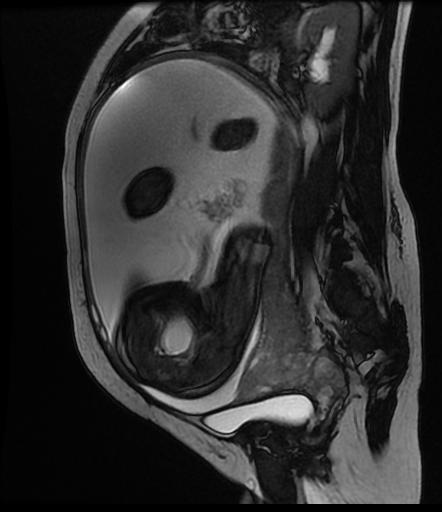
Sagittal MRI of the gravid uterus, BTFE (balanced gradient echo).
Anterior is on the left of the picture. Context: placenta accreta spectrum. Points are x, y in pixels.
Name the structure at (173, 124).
Amniotic fluid.
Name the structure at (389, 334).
Gluteal muscle.
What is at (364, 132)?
Paraspinal muscle.
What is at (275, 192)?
Placenta.
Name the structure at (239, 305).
Fetal limb.